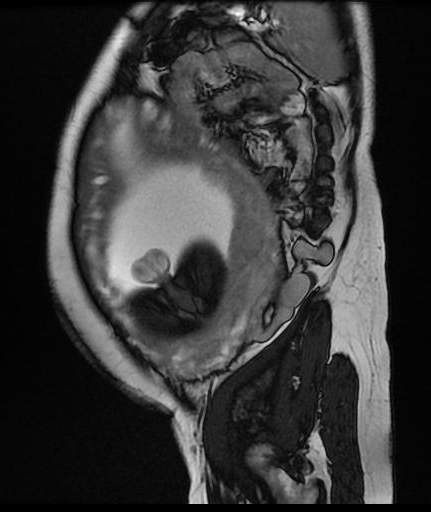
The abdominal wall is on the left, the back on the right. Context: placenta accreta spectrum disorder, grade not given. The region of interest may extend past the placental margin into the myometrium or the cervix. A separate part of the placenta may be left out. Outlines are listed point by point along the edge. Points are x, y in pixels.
Sagittal MRI of a pregnant patient, balanced turbo field echo.
Placenta accreta region of interest: outline (143, 99) (164, 100) (242, 162) (273, 203) (281, 232) (278, 276) (269, 301) (245, 330) (234, 355) (206, 373) (189, 377) (157, 366) (146, 356) (121, 305) (148, 332) (164, 339) (185, 340) (202, 328) (215, 313) (229, 278) (237, 225) (235, 200) (226, 187) (206, 177) (198, 162) (169, 159) (142, 149) (136, 118).
From top to bottom the region covers roughly 55% of the picture.